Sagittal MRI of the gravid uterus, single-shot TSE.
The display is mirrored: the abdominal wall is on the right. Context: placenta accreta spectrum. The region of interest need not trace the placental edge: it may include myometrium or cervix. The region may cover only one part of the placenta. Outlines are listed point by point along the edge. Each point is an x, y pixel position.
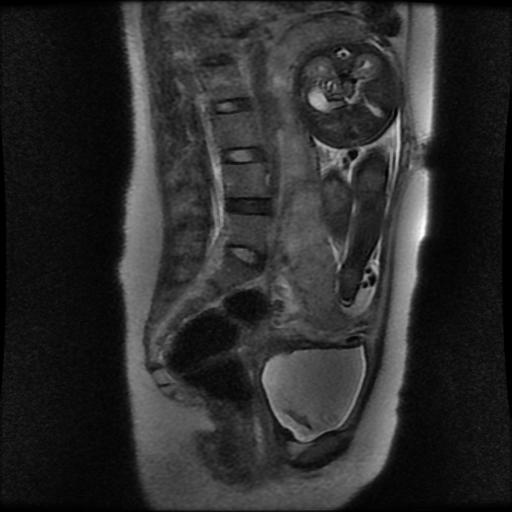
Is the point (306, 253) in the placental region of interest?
Yes, it lies within the region.
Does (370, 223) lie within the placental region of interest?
No, it is outside.
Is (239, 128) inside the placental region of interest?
No.
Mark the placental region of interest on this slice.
Placental region of interest: outline (334, 13) (300, 19) (280, 34) (265, 66) (265, 81) (278, 119) (281, 166) (268, 319) (280, 334) (340, 340) (349, 334) (334, 304) (333, 254) (319, 208) (314, 147) (290, 113) (284, 81) (301, 49) (325, 38) (366, 37) (362, 22) (352, 15).